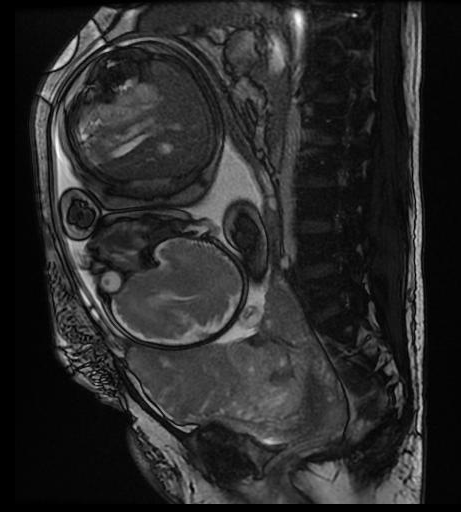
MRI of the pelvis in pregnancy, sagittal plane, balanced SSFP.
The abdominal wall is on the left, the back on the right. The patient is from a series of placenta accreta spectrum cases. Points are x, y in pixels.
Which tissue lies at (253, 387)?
Placenta.
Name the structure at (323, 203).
Maternal vertebral body.
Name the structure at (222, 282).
Fetal brain.